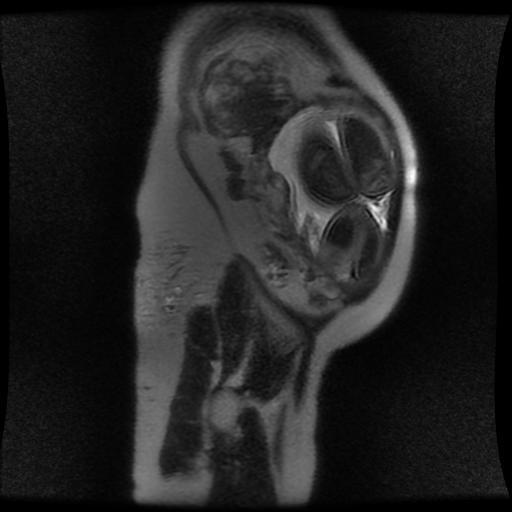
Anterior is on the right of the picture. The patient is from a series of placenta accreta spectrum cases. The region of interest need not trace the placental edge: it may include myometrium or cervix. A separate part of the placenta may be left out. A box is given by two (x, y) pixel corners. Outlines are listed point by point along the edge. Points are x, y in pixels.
Placental MRI, sagittal, single-shot TSE, slices from one side toward the other.
Image 1: region of interest for placenta accreta, outline (264, 160) (254, 188) (261, 222) (282, 243) (300, 251) (298, 235) (287, 218) (285, 181).
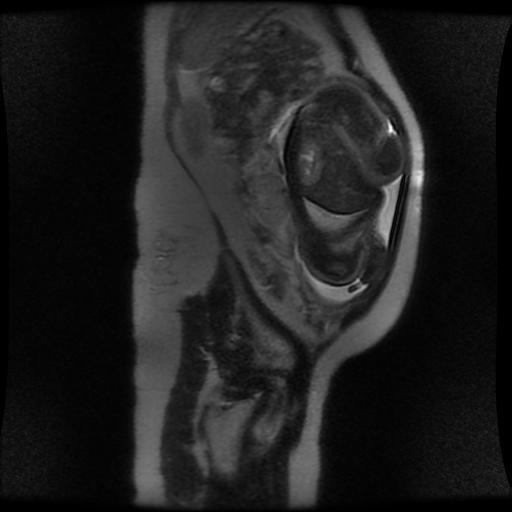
Image 2: region of interest, outline (261, 132) (244, 169) (248, 197) (256, 225) (272, 247) (287, 256) (294, 251) (294, 229) (277, 153).
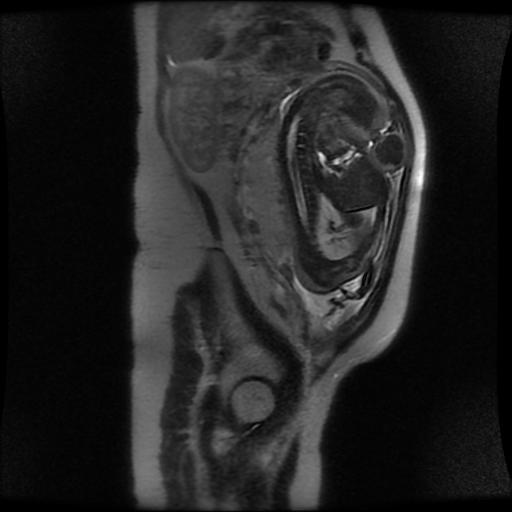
Image 3: region of interest, outline (266, 105) (243, 138) (236, 190) (255, 247) (292, 283) (292, 231) (276, 174) (280, 120).
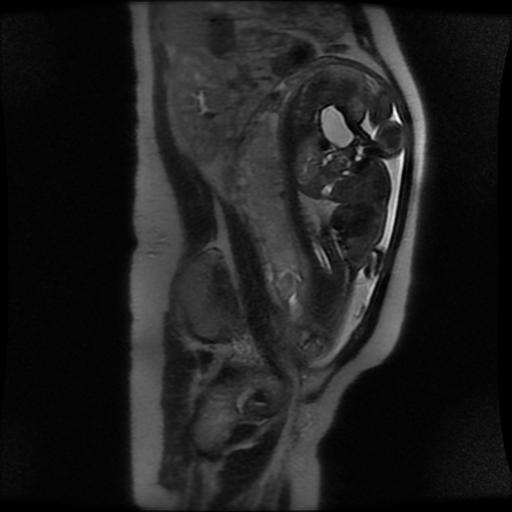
Image 4: region of interest, outline (281, 87) (251, 114) (236, 162) (247, 223) (281, 305) (297, 276) (279, 158).
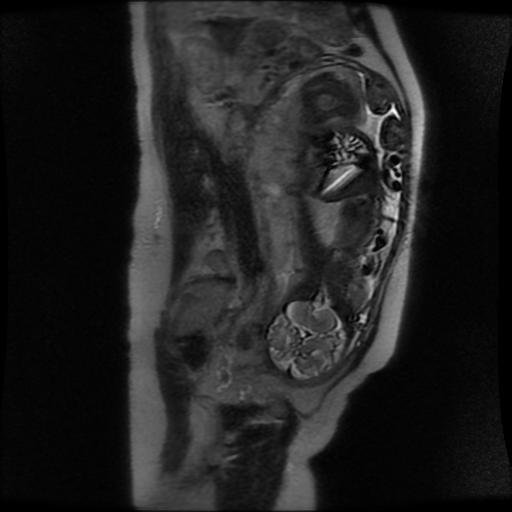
Image 5: region of interest, box (250, 74)-(299, 321).
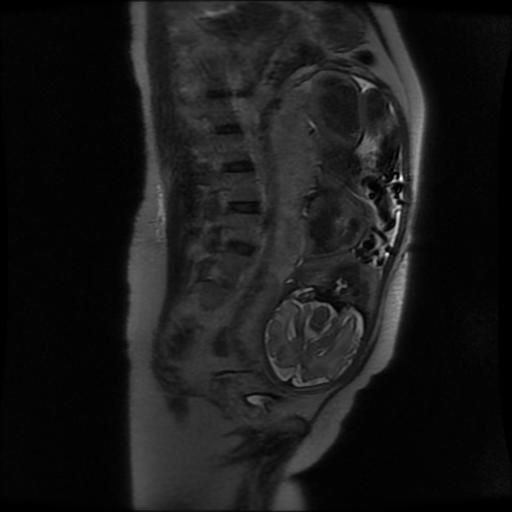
Image 6: region of interest, outline (303, 69) (278, 94) (262, 125) (269, 221) (254, 279) (233, 318) (238, 347) (256, 369) (262, 369) (264, 323) (304, 230) (299, 198) (312, 165).
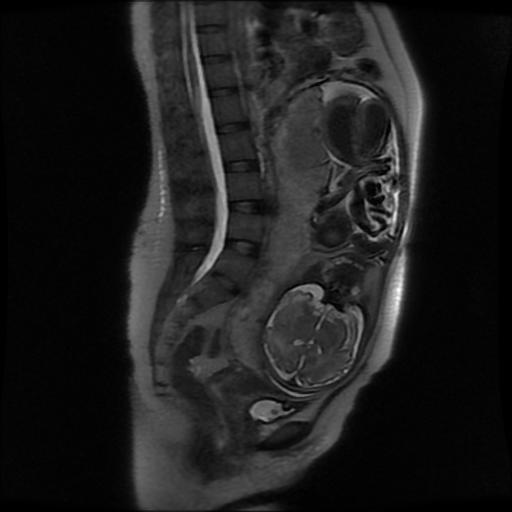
Image 7: region of interest, outline (309, 83) (280, 97) (265, 124) (272, 197) (261, 254) (229, 319) (232, 360) (207, 383) (235, 405) (277, 389) (256, 336) (271, 295) (303, 261) (311, 207) (327, 181) (319, 93).
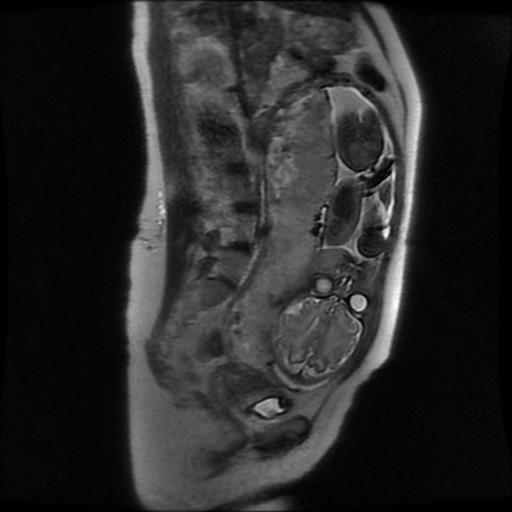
Image 8: region of interest, outline (305, 81) (283, 95) (267, 119) (263, 217) (254, 255) (226, 312) (230, 358) (213, 371) (215, 391) (228, 405) (246, 405) (279, 386) (269, 359) (270, 302) (309, 252) (334, 177) (328, 101).
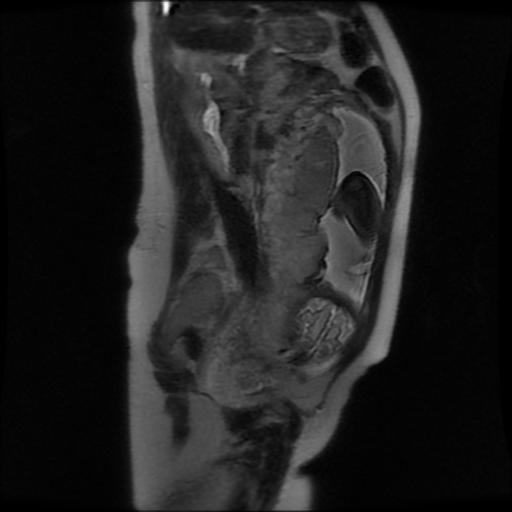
Image 9: region of interest, outline (309, 99) (294, 108) (277, 131) (263, 181) (265, 279) (254, 312) (254, 340) (265, 356) (277, 363) (292, 361) (282, 336) (281, 315) (307, 284) (325, 246) (324, 232) (315, 228) (315, 219) (332, 177) (339, 122) (330, 106).
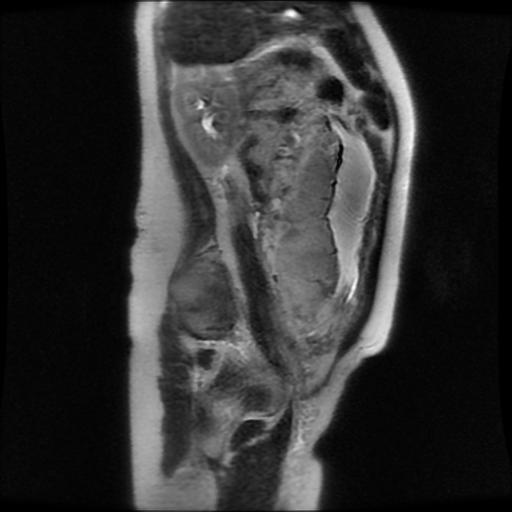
Image 10: region of interest, box (256, 109)-(351, 357).
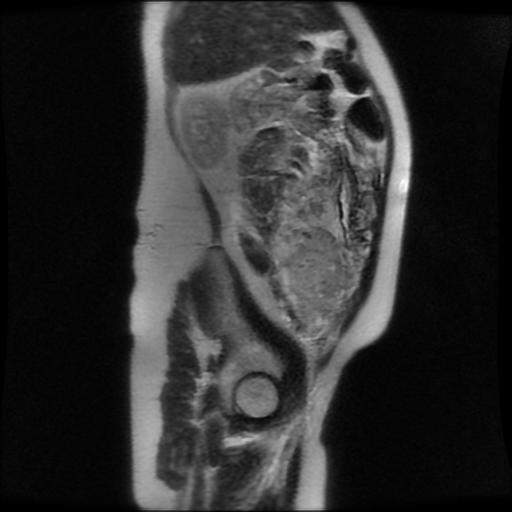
Image 11: region of interest, box (272, 138)-(350, 333).